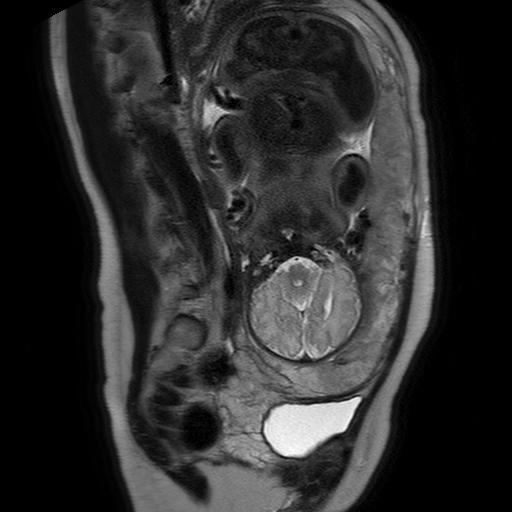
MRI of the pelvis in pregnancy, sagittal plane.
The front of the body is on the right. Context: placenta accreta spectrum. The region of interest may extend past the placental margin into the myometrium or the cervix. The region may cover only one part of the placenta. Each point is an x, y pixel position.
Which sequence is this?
Single-shot turbo spin echo.
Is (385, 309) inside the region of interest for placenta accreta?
Yes.
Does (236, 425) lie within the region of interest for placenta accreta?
No, it lies outside the region.
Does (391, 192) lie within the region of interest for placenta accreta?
Yes, it lies within the region.